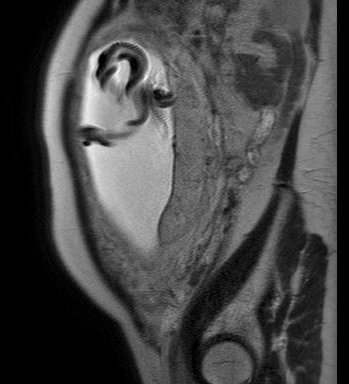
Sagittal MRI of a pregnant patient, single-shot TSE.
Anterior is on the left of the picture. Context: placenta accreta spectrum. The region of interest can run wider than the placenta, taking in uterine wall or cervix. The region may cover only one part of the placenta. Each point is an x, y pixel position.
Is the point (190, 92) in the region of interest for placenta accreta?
Yes, it is inside.
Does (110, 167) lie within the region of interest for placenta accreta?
No, it is outside.
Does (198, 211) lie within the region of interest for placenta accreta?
Yes, it lies within the region.